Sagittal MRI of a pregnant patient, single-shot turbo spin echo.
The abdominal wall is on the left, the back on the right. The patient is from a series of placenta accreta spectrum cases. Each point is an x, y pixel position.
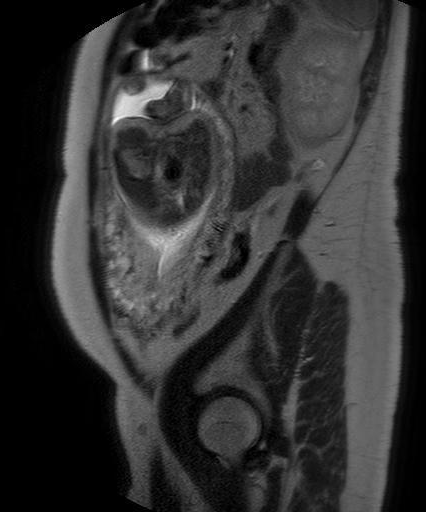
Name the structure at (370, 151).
Subcutaneous fat.
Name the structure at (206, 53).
Maternal bowel.
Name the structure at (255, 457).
Hip bone.
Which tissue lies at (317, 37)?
Maternal kidney.
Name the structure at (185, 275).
Placenta.